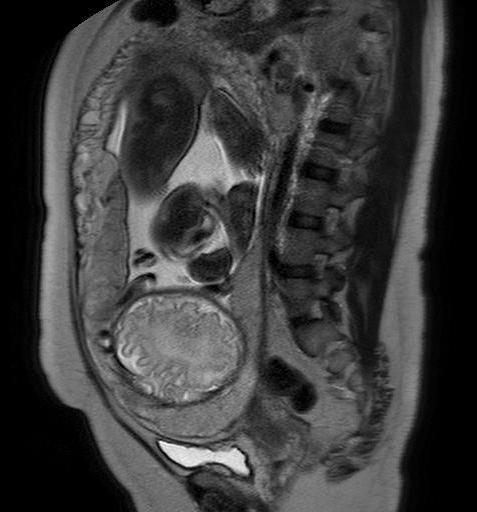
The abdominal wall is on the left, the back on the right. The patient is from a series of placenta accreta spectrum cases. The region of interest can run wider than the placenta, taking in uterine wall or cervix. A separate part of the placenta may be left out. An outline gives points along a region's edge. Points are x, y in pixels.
Placental MRI, sagittal, single-shot TSE.
The placenta accreta region of interest spans about 60% of the picture's height. It takes up about 8% of the picture's area.
Placenta accreta region of interest: outline 108,163 123,191 125,250 123,278 99,330 105,359 126,386 149,399 213,398 242,366 233,298 240,267 260,233 260,385 305,425 297,455 262,464 237,447 211,450 159,435 133,418 101,376 84,347 75,249 79,218.